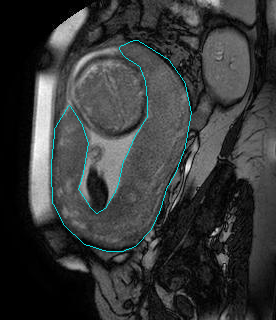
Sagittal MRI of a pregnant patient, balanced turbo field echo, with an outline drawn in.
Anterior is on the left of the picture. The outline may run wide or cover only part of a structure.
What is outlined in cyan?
The placental region of interest. It fills about 15% of the picture.